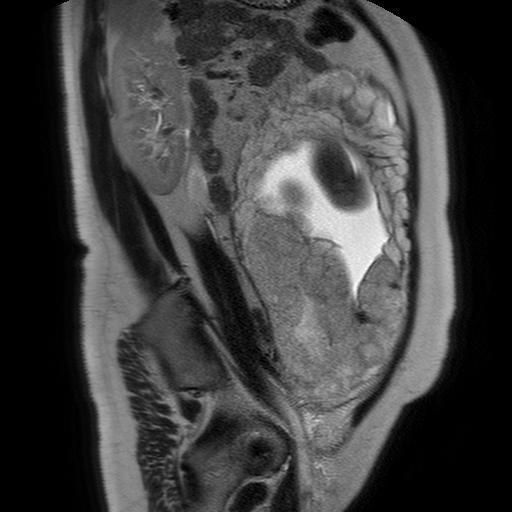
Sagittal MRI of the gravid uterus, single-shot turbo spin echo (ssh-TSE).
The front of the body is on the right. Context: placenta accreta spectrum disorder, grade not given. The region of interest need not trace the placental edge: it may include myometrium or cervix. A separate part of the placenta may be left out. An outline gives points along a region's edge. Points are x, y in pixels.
Placenta accreta region of interest: outline 248,198 234,203 232,233 297,400 320,408 366,392 391,365 406,311 403,233 368,268 359,309 352,305 339,249 304,238 295,220 254,210.
Measurements: At its thickest the region measures about 45% of its long extent. It fills about 8% of the picture.